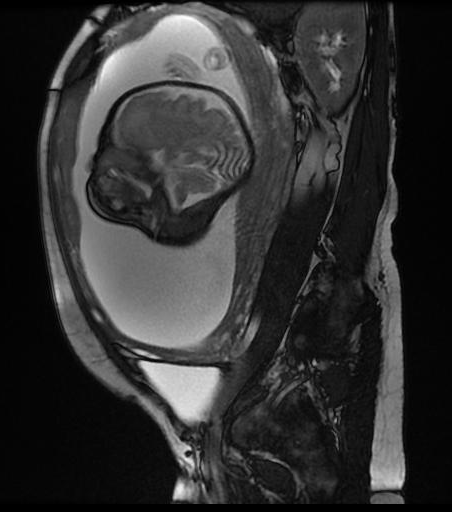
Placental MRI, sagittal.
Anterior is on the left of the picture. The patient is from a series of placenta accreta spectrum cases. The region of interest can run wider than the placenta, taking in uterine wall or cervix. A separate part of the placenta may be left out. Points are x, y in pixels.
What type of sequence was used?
Balanced steady-state free precession.
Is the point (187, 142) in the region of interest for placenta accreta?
No.
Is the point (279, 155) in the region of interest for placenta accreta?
Yes.
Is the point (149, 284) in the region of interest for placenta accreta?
No.